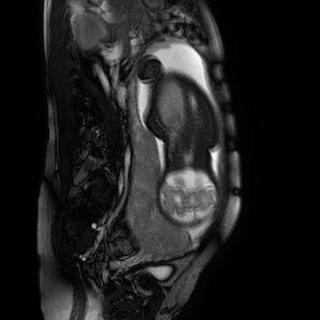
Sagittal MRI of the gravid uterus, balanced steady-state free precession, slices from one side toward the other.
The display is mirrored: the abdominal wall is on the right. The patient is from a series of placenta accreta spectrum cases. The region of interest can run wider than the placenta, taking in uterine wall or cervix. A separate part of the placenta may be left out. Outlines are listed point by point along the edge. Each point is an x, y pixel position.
Image 1: placenta accreta region of interest, outline (132, 123) (129, 128) (134, 156) (131, 187) (126, 201) (128, 225) (144, 258) (166, 258) (187, 252) (192, 247) (188, 235) (168, 223) (155, 205) (153, 188) (158, 166) (154, 141) (148, 132).
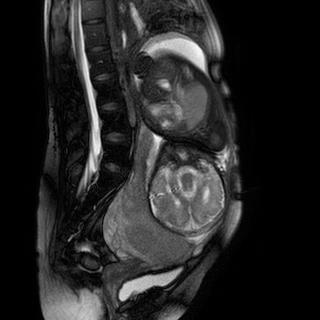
Image 2: region of interest, outline (141, 125) (137, 125) (129, 177) (104, 219) (104, 237) (119, 260) (106, 265) (104, 280) (109, 286) (141, 274) (173, 269) (193, 250) (193, 242) (165, 231) (148, 213) (143, 166) (151, 134).
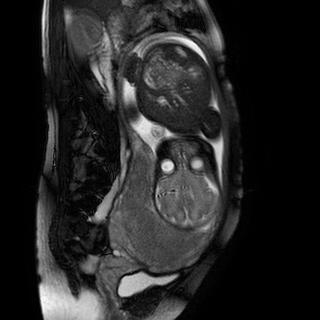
Image 3: region of interest, outline (132, 132) (125, 132) (131, 153) (109, 216) (115, 254) (103, 255) (98, 263) (100, 282) (110, 286) (140, 269) (152, 275) (170, 275) (196, 262) (212, 236) (211, 229) (188, 232) (153, 215) (153, 158).
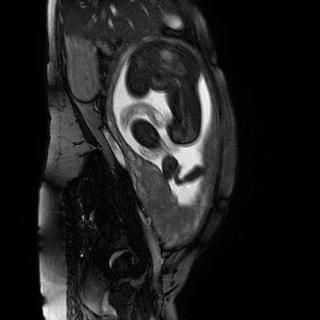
Image 4: region of interest, outline (125, 151) (133, 185) (160, 243) (174, 246) (184, 242) (200, 224) (205, 202) (179, 207) (160, 172) (145, 159).
The region is largest on image 3.